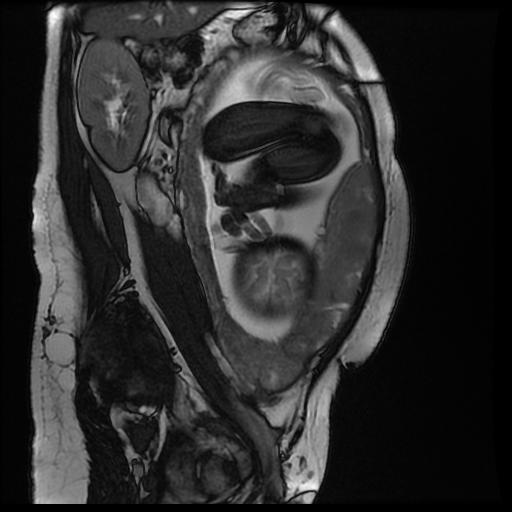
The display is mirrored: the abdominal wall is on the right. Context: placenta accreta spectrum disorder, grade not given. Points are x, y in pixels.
MRI of the pelvis in pregnancy, sagittal plane, BTFE (balanced gradient echo).
Position of the maternal bowel: (163, 45).
Position of the maternal kidney: (96, 62).
Position of the fetal limb: (247, 122).
Position of the placenta: (355, 218).
Position of the iliopsoas muscle: (170, 277).
Position of the subcutaneous fat: (58, 381).
Position of the gluteal muscle: (110, 472).